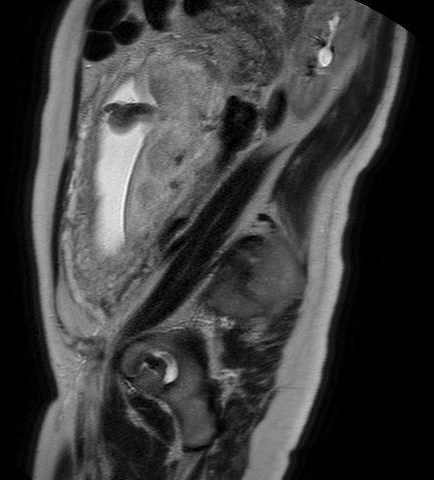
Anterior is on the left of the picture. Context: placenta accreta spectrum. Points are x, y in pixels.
Placental MRI, sagittal, single-shot TSE.
Gluteal muscle: (322, 146) and (294, 186).
Placenta: (159, 157) and (137, 216).
Amniotic fluid: (107, 215).
Hip or thigh muscle: (119, 435).